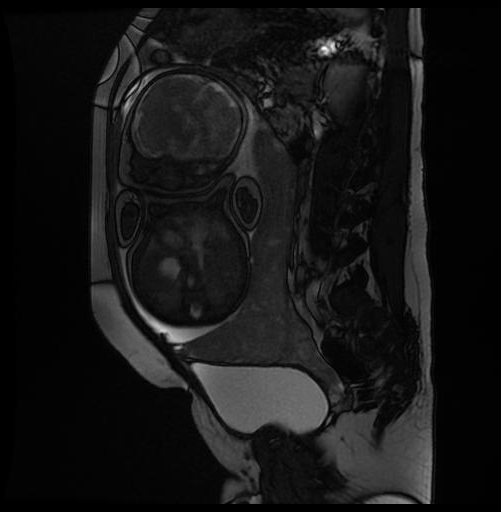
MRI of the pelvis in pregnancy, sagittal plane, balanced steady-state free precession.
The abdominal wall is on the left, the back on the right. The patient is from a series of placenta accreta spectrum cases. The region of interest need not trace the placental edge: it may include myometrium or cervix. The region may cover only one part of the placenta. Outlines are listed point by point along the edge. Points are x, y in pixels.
Region of interest for placenta accreta: outline (266, 120) (293, 160) (288, 279) (314, 344) (337, 378) (330, 387) (298, 368) (218, 364) (179, 351) (227, 321) (245, 299) (252, 241) (264, 211) (254, 137).
- The region fills about 5% of the picture.
- It is at most about 25% as thick as it is long.